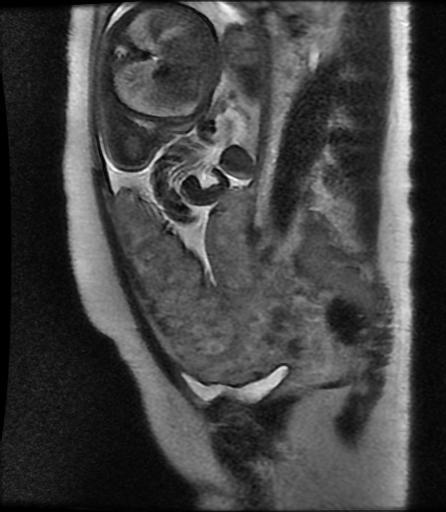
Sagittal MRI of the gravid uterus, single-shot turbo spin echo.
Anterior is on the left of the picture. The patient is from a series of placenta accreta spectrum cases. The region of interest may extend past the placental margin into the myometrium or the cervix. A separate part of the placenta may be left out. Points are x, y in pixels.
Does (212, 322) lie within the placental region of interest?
Yes, it lies within the region.
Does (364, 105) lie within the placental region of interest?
No.
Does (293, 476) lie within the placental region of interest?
No.